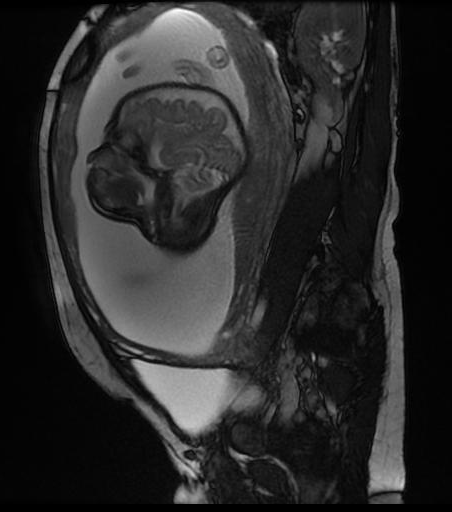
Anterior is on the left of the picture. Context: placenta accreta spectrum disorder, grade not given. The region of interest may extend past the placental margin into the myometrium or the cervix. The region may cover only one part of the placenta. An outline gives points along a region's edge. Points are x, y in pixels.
Sagittal MRI of the gravid uterus, balanced steady-state free precession.
Placental region of interest: outline 206,5 250,13 278,50 296,166 267,242 247,347 238,359 217,366 205,362 229,316 236,277 234,202 253,163 254,144 244,80 224,31 198,9.
The region fills about 6% of the picture. It spans about 70% of the picture's height.